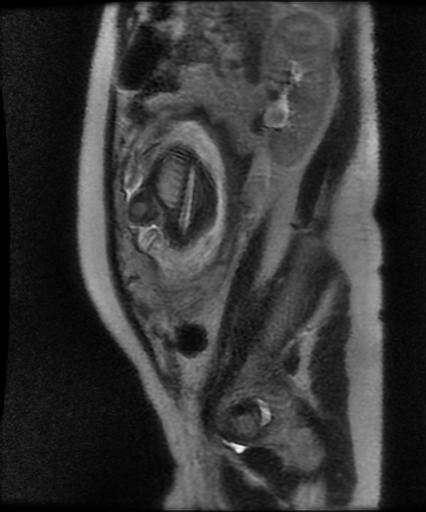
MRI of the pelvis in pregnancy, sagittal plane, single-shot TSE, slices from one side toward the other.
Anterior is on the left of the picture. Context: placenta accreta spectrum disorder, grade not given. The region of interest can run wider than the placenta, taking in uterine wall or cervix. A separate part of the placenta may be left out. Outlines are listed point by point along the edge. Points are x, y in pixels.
Image 1: placental region of interest, outline 119,189 121,216 136,250 144,260 158,268 162,288 180,292 204,276 226,253 221,272 203,303 167,328 151,322 137,300 121,261 117,232.
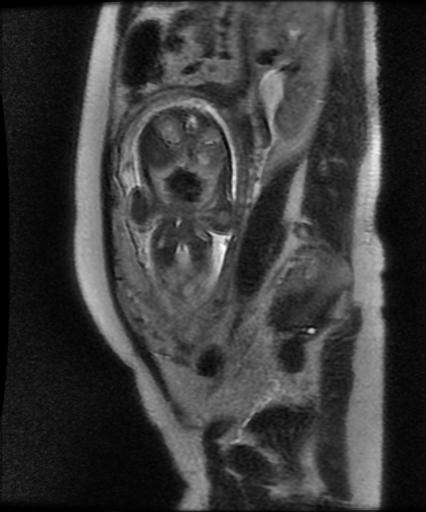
Image 2: region of interest, outline 126,222 152,301 169,318 193,313 226,275 222,310 210,335 191,352 168,355 136,324 121,291 116,261 119,234.
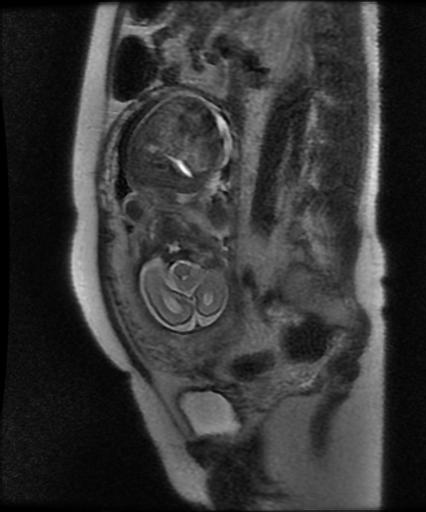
Image 3: region of interest, outline 111,202 129,242 131,274 145,317 164,334 192,339 215,329 226,318 238,296 238,323 230,350 212,366 195,370 163,367 143,349 119,307 110,281.
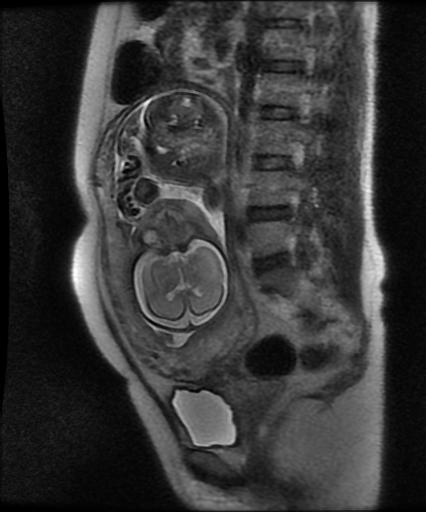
Image 4: region of interest, outline 112,134 107,148 107,180 130,246 132,305 148,330 161,343 189,346 221,322 240,284 252,306 254,325 249,345 219,370 192,381 175,379 149,364 126,335 114,307 103,265 102,200 96,185 104,144.
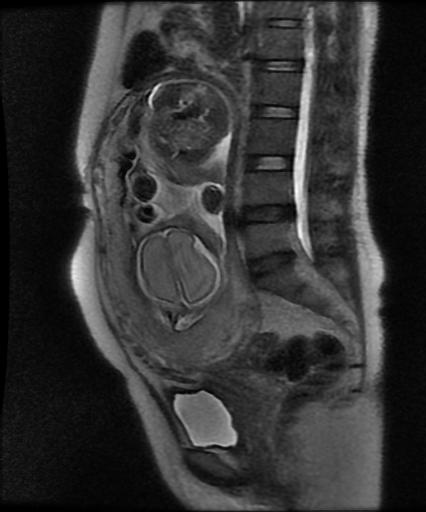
Image 5: region of interest, outline 116,133 112,164 116,168 119,208 126,225 133,285 150,312 163,324 179,330 194,328 207,316 221,292 232,232 236,254 254,289 260,310 260,323 252,334 242,368 258,377 275,380 279,392 270,399 248,403 224,391 170,377 152,365 121,325 100,270 102,215 93,178 98,156 108,138.
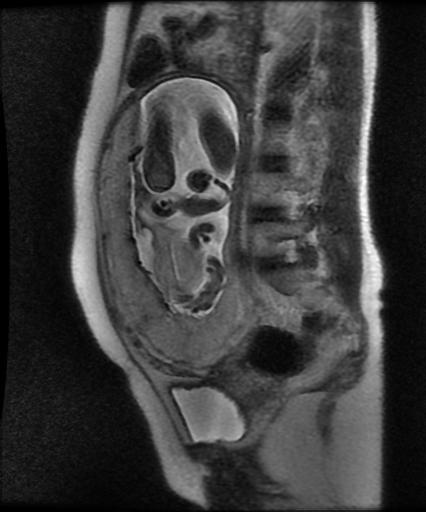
Image 6: region of interest, outline 134,102 127,223 142,269 157,289 163,307 173,314 202,319 222,299 227,281 223,247 238,187 238,260 250,317 245,339 227,359 204,374 186,375 158,367 141,352 119,315 98,204 106,146 121,116.
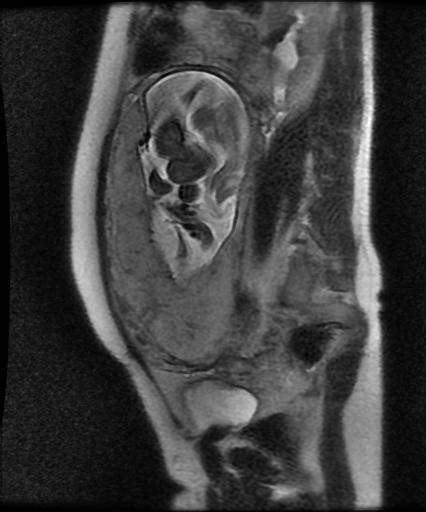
Image 7: region of interest, outline 141,96 146,135 138,168 166,277 182,286 197,283 237,226 239,310 230,345 210,369 156,365 131,344 114,311 103,235 106,194 113,141.
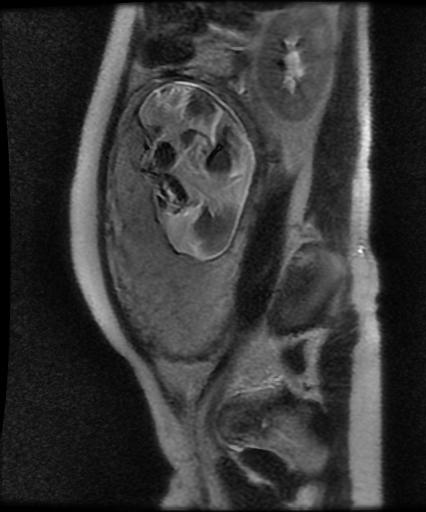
Image 8: region of interest, outline 134,104 146,145 141,174 171,250 195,266 214,260 237,243 253,203 233,303 217,344 196,359 165,358 145,342 121,305 111,267 107,176 114,141.
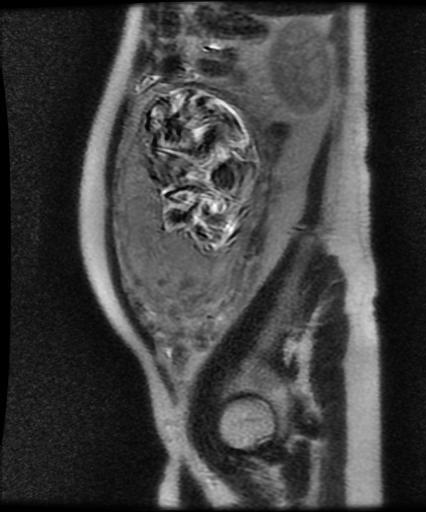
Image 9: region of interest, outline 134,135 142,140 158,188 166,234 180,234 217,256 255,220 229,303 201,340 167,339 145,326 124,292 115,178.
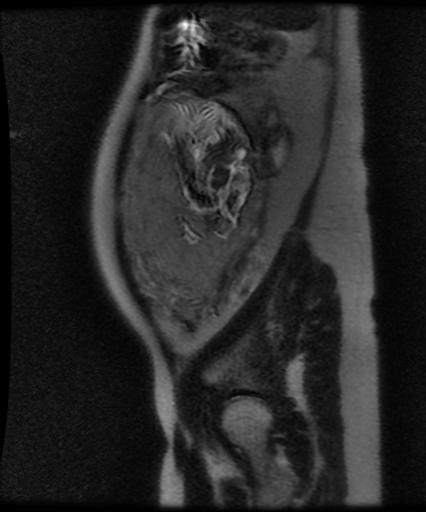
Image 10: region of interest, outline 150,127 159,130 169,157 170,194 182,230 204,240 230,235 249,207 261,207 244,269 223,309 203,321 184,315 135,275 121,218 131,166.
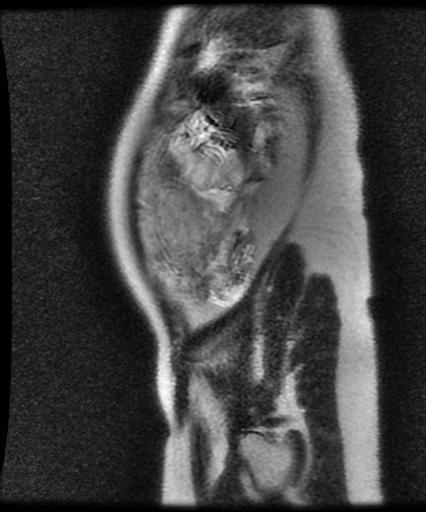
Image 11: region of interest, outline 165,154 189,195 214,214 222,215 242,201 248,206 242,239 220,256 208,282 185,278 170,261 150,220 153,166.